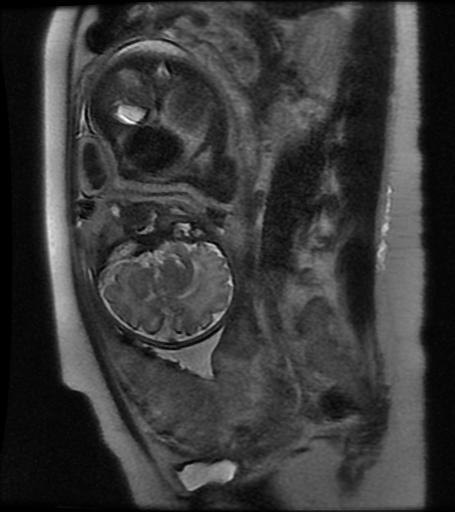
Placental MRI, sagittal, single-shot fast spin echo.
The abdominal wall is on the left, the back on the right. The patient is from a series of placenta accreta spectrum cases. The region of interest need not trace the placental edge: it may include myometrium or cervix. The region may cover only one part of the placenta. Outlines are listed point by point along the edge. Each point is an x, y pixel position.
The placental region of interest spans about 50% of the picture's height. It takes up about 8% of the picture's area.
Position of the placental region of interest: outline 241,193 254,210 251,258 259,320 288,382 293,419 255,453 189,453 161,441 121,383 105,351 90,288 108,327 131,348 197,382 213,381 218,342 241,306 240,271 226,243.